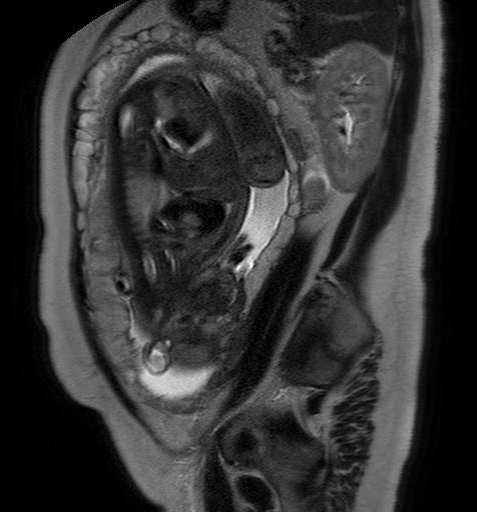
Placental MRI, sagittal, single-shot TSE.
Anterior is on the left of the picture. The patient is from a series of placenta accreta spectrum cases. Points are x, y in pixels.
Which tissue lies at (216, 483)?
Hip or thigh muscle.
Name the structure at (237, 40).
Maternal bowel.
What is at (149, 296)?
Fetal limb.
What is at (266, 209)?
Amniotic fluid.
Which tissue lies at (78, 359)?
Subcutaneous fat.